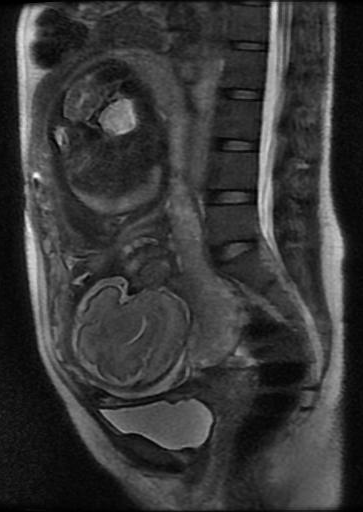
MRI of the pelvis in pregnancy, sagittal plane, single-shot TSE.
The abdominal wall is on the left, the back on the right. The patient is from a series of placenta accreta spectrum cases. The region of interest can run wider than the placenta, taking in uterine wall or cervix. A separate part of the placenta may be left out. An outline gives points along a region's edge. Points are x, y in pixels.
The placenta accreta region of interest is at most about 10% as thick as it is long. It fills about 7% of the picture.
Position of the placenta accreta region of interest: outline 130,50 160,55 172,66 188,99 185,161 204,252 214,272 235,286 241,324 217,369 251,368 256,375 249,403 237,410 221,410 193,394 189,386 188,336 195,316 171,220 173,152 169,124 154,88 116,53.